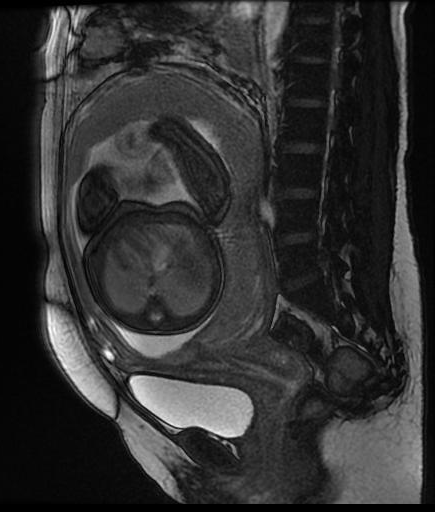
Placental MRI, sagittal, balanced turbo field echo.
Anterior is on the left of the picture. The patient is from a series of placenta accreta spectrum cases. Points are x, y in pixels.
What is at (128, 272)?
Fetal brain.
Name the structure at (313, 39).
Maternal vertebral body.
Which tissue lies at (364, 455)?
Subcutaneous fat.
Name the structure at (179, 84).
Placenta.